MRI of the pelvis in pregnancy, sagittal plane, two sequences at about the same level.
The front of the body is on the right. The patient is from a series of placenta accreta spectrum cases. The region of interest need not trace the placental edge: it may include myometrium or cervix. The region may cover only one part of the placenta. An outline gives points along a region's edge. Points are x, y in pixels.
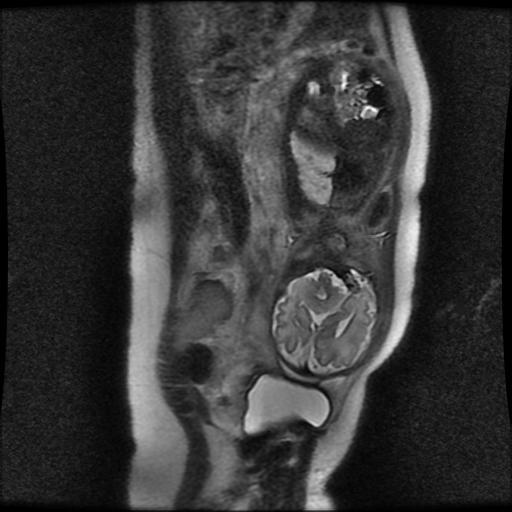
Image 1, single-shot turbo spin echo (ssh-TSE): region of interest for placenta accreta, outline 298,65 280,67 259,98 253,144 258,191 268,231 265,256 247,315 247,343 261,369 275,371 278,368 268,318 289,248 277,166 279,131.
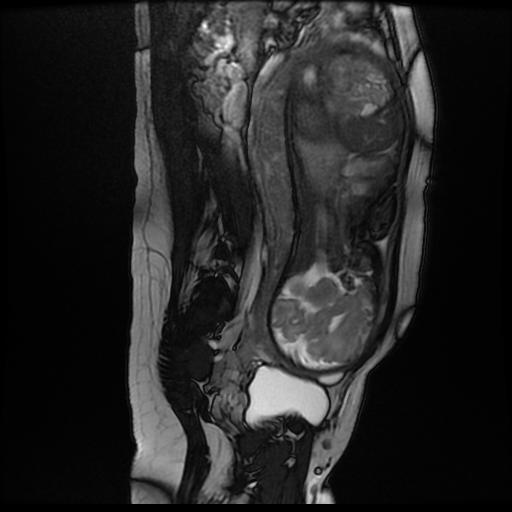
Image 2, balanced SSFP: region of interest, outline 292,52 260,101 251,139 263,230 263,272 253,315 253,334 257,353 263,359 281,363 271,348 264,322 267,299 284,263 294,224 282,119 286,81 294,58.